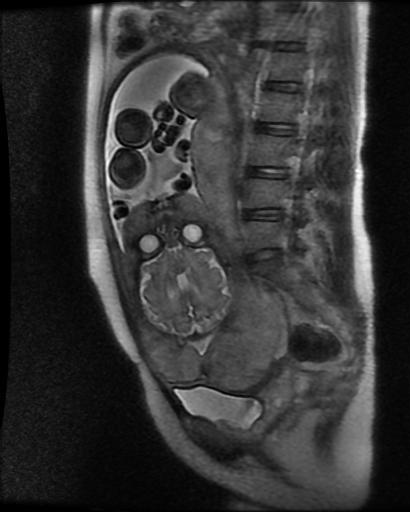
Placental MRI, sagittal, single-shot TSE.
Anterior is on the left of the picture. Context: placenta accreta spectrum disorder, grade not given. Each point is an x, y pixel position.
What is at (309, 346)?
Rectum or sigmoid colon.
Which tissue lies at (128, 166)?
Fetal limb.
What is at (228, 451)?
Pubic bone.
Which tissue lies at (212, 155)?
Placenta.
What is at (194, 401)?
Maternal bladder.